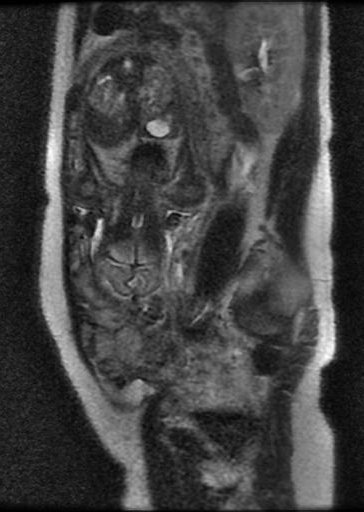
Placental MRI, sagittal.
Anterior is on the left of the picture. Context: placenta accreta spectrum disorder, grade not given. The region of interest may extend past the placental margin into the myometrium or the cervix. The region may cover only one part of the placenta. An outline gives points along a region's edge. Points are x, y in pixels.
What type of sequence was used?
Single-shot turbo spin echo (ssh-TSE).
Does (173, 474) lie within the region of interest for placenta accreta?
No.
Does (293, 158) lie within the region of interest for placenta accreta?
No, it lies outside the region.
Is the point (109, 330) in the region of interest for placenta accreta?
Yes, it is inside.
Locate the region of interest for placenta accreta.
Region of interest for placenta accreta: outline (209, 203) (193, 248) (196, 283) (184, 320) (188, 364) (180, 376) (165, 384) (147, 376) (114, 384) (99, 366) (80, 320) (75, 261) (82, 237) (96, 276) (146, 333) (160, 327) (179, 235).